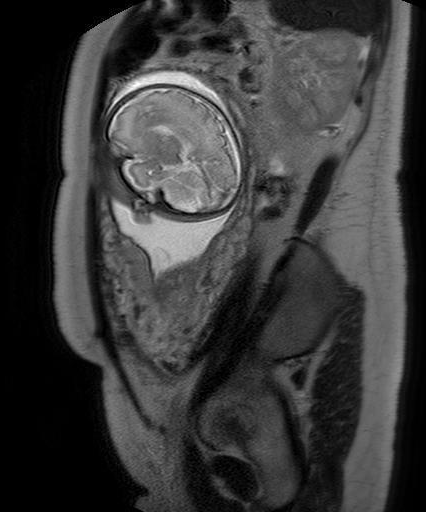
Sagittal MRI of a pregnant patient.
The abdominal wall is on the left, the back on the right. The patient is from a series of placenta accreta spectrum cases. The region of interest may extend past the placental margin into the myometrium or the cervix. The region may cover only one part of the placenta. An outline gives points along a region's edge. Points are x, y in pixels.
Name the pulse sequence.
Single-shot turbo spin echo (ssh-TSE).
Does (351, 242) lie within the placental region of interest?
No.
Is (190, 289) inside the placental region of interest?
Yes, it lies within the region.
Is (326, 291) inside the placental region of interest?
No.
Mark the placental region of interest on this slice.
Placental region of interest: outline 105,197 114,227 142,252 153,277 173,264 194,259 218,230 254,219 241,256 224,279 206,326 180,372 171,372 147,353 119,319 102,266.